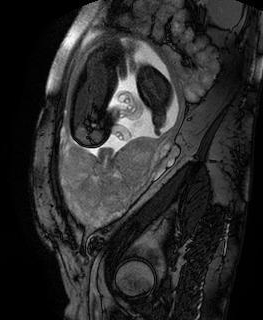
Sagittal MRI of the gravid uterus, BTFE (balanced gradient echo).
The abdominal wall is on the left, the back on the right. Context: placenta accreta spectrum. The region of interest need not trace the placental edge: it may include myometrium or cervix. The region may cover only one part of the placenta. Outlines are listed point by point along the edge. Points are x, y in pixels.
- The placenta accreta region of interest takes up about 8% of the picture's area.
- From top to bottom the region covers roughly 30% of the picture.
Position of the placenta accreta region of interest: outline 173,128 161,163 118,220 100,229 85,229 76,223 62,198 57,168 62,152 77,146 100,162 107,162 131,140 157,140.